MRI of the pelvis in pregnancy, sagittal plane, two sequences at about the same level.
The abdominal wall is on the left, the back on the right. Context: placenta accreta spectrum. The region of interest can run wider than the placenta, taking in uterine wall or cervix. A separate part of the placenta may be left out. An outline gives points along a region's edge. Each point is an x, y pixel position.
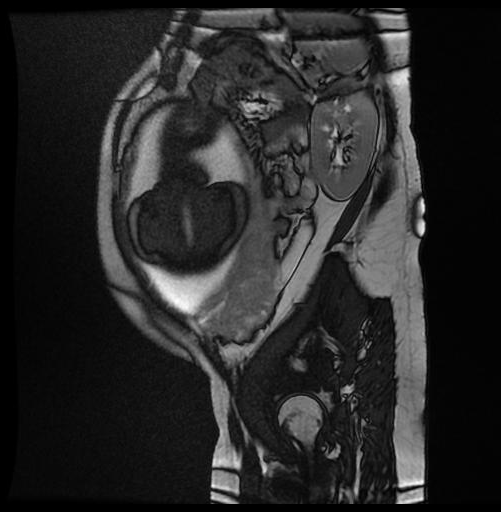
Image 1, balanced steady-state free precession: placenta accreta region of interest, outline 252,149 268,195 278,266 277,296 268,319 249,339 216,341 195,316 232,270 251,223 253,182 247,156.
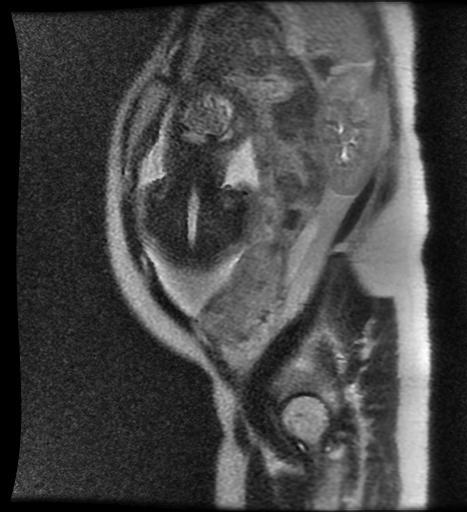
Image 2, single-shot TSE: region of interest, outline 259,128 284,211 281,310 251,343 230,347 199,326 197,311 230,279 251,243 264,173.